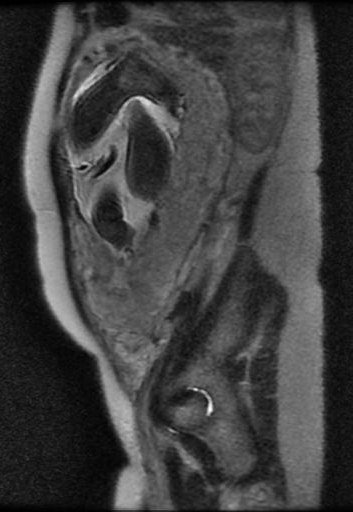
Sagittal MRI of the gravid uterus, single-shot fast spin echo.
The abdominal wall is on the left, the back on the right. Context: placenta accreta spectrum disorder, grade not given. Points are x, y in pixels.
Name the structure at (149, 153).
Fetal limb.
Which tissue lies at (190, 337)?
Iliopsoas muscle.
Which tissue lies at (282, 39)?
Paraspinal muscle.
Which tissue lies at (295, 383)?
Subcutaneous fat.
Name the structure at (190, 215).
Placenta.